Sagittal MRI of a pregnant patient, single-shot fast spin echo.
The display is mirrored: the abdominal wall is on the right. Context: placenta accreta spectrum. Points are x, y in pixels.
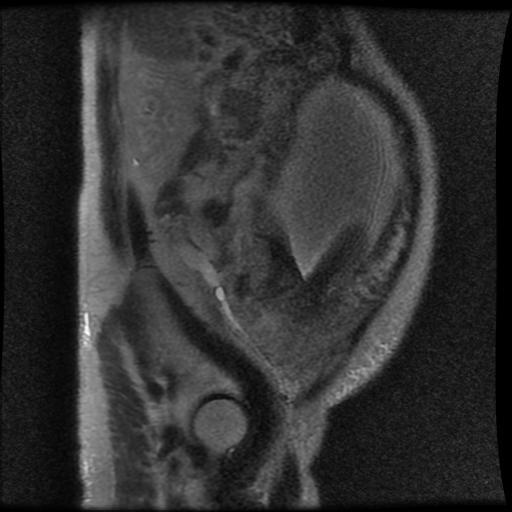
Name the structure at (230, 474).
Hip or thigh muscle.
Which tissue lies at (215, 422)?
Femoral head.
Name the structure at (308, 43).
Maternal bowel.